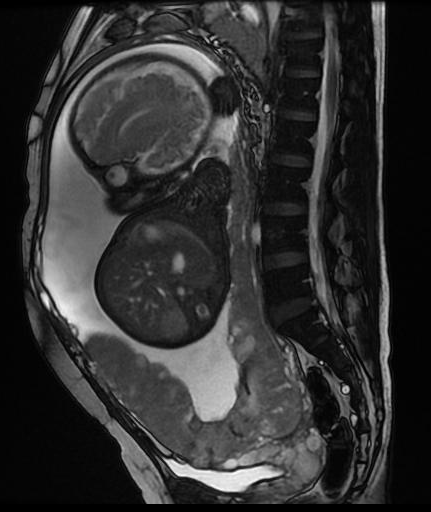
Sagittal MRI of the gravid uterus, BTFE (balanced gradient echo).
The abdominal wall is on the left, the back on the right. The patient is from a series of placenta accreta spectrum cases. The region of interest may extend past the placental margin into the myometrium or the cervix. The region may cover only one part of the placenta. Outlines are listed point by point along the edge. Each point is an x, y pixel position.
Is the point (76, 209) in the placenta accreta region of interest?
No.
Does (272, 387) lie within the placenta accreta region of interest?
Yes, it lies within the region.
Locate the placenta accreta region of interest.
Placenta accreta region of interest: outline 243,134 254,263 261,277 263,306 284,344 295,349 321,455 309,485 301,485 271,464 225,473 190,465 148,434 108,383 98,381 86,351 87,340 95,334 124,339 152,366 165,365 168,375 184,385 198,420 220,422 230,412 239,389 239,370 229,335 229,297 237,247 232,210.